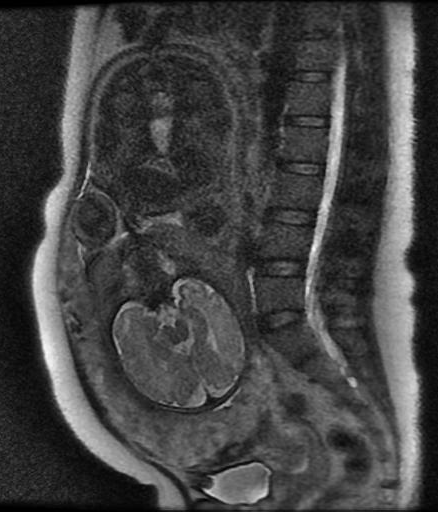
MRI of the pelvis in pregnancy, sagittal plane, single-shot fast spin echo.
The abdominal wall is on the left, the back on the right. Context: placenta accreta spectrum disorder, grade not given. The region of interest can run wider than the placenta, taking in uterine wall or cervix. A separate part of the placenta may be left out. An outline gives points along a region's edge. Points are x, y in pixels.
{"placenta accreta region of interest": "outline 71,225 105,355 133,401 172,415 215,414 241,389 259,348 275,364 283,408 307,438 301,466 259,457 204,468 175,464 124,434 89,386 64,316 60,269"}
The region takes up about 7% of the picture's area.